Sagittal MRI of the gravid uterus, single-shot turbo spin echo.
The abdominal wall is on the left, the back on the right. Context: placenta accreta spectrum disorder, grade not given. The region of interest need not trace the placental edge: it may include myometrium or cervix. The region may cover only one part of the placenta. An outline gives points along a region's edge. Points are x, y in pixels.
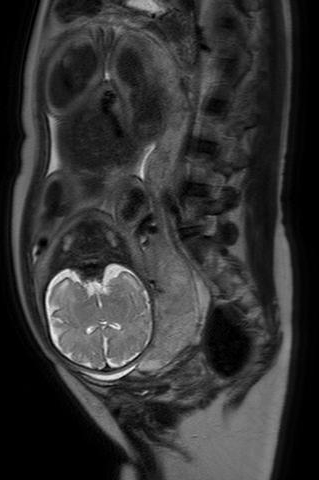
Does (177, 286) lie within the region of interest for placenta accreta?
Yes, it lies within the region.
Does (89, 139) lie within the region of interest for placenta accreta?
No, it lies outside the region.
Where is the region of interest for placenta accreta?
Region of interest for placenta accreta: outline 144,28 153,32 173,59 189,101 188,123 171,175 167,211 176,245 199,276 209,299 190,354 162,379 131,383 120,377 135,371 141,356 154,342 154,285 145,246 156,219 156,206 145,171 164,135 169,113 162,80 131,30.